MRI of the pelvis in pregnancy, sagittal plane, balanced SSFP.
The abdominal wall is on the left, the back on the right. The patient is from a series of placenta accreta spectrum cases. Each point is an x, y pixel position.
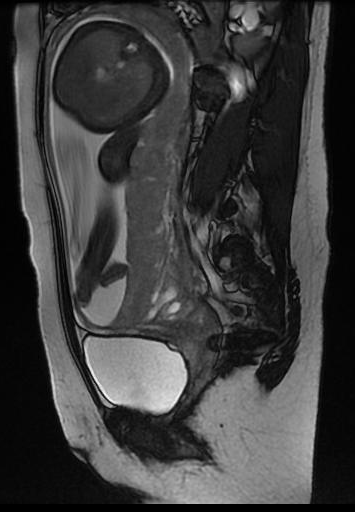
Fetal brain: (89, 102).
Paraspinal muscle: (267, 125) and (274, 172).
Amniotic fluid: (68, 154).
Rectum or sigmoid colon: (240, 346).
Maternal bladder: (141, 375).